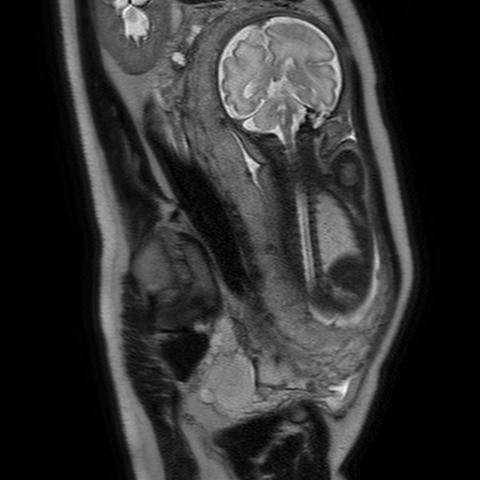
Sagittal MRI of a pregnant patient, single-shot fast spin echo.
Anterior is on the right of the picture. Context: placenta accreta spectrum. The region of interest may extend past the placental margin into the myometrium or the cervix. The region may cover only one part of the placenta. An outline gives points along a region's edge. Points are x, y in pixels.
The region of interest for placenta accreta takes up about 6% of the picture's area.
Region of interest for placenta accreta: outline 267,5 229,10 199,34 186,64 188,136 233,229 245,271 278,349 307,374 331,381 353,370 361,355 346,335 309,318 291,283 271,261 262,202 238,147 220,125 210,76 213,53 225,30 249,16 287,8.